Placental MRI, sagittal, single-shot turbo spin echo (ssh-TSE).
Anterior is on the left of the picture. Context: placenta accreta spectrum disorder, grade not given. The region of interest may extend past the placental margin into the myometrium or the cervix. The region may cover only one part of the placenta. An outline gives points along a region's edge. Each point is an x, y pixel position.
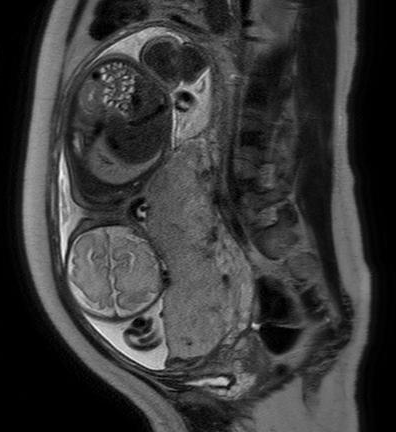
Placenta accreta region of interest: outline 218,131 217,205 249,261 251,314 217,361 181,376 160,375 170,356 164,309 169,266 149,224 149,193 181,147.
The region takes up about 10% of the picture's area.